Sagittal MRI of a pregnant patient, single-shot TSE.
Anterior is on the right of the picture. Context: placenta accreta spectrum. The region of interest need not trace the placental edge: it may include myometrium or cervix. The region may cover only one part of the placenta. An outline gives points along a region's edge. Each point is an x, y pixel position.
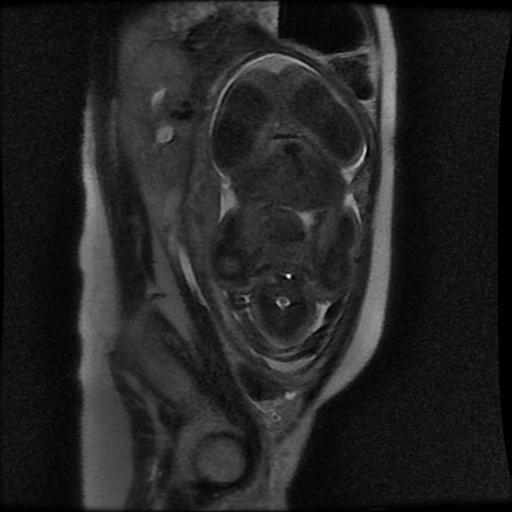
Position of the placenta accreta region of interest: outline 199,118 187,193 184,236 194,272 219,322 230,337 246,350 227,301 209,271 208,237 215,221 217,187 208,166.
The region takes up about 2% of the picture's area.